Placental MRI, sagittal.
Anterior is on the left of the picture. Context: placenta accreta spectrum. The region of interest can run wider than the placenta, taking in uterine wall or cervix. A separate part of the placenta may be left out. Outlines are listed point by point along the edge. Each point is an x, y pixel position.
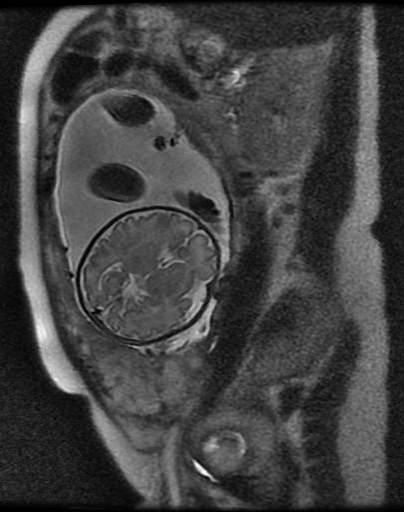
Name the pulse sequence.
Single-shot turbo spin echo.
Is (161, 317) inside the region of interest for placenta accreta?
No.
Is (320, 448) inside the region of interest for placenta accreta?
No, it lies outside the region.
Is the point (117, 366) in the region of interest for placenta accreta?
Yes.
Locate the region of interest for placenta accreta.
Region of interest for placenta accreta: outline 53,234 61,247 77,310 101,332 135,348 159,368 160,355 182,353 205,338 208,355 202,389 187,414 171,421 150,421 108,399 72,339 48,262.